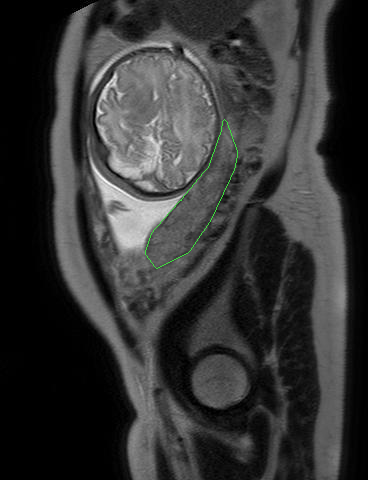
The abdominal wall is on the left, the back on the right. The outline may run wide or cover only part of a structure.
MRI of the pelvis in pregnancy, sagittal plane, single-shot TSE, with an outline drawn in.
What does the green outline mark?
The placental region of interest. It is at most about 25% as thick as it is long. It fills about 2% of the picture.